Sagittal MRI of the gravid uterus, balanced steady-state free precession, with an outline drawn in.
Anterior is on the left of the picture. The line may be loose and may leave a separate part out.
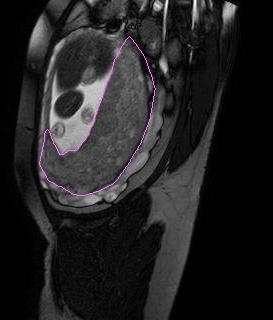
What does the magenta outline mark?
The region of interest for placenta accreta. From top to bottom the region covers roughly 50% of the picture. It takes up about 9% of the picture's area.